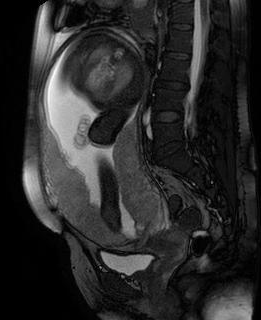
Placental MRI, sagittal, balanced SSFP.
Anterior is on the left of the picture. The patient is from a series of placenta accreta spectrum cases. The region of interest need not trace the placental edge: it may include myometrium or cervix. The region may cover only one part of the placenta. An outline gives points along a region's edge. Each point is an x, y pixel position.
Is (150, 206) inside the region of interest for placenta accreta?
Yes, it is inside.
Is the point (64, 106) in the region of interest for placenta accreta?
No.
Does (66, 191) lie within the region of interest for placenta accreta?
Yes, it is inside.
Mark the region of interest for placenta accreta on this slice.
Region of interest for placenta accreta: outline (140, 114) (143, 153) (149, 173) (164, 193) (166, 225) (185, 233) (188, 241) (185, 258) (178, 264) (167, 262) (148, 252) (115, 251) (98, 244) (78, 232) (57, 213) (45, 190) (41, 167) (43, 123) (47, 124) (65, 164) (83, 177) (88, 190) (87, 205) (95, 207) (97, 219) (103, 222) (106, 229) (134, 240) (137, 237) (135, 220) (121, 199) (113, 153) (121, 132).